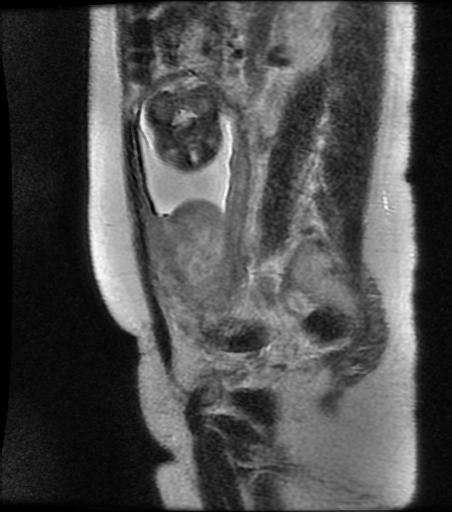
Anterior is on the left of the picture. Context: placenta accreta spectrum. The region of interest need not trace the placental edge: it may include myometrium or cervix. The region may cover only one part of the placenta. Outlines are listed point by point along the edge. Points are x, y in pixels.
Sagittal MRI of a pregnant patient, single-shot fast spin echo.
Measurements: The placental region of interest spans about 25% of the picture's height.
Position of the placental region of interest: outline 189,199 225,215 239,209 245,278 211,335 190,336 179,325 160,297 148,249 145,221 169,218.